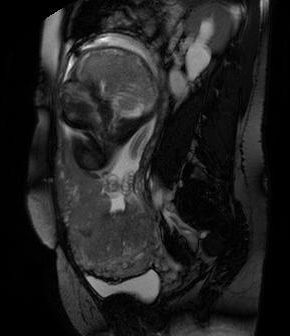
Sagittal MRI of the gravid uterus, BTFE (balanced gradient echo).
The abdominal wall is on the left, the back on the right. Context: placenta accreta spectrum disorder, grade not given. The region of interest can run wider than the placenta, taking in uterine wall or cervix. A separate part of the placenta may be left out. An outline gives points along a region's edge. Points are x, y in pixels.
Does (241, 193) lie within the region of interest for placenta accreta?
No, it is outside.
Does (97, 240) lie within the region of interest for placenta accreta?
Yes, it is inside.
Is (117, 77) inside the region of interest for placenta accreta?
No, it lies outside the region.
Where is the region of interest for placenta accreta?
Region of interest for placenta accreta: outline 60,125 76,165 107,195 109,214 124,210 125,199 142,174 144,194 160,224 162,252 145,274 111,284 84,270 72,253 57,198.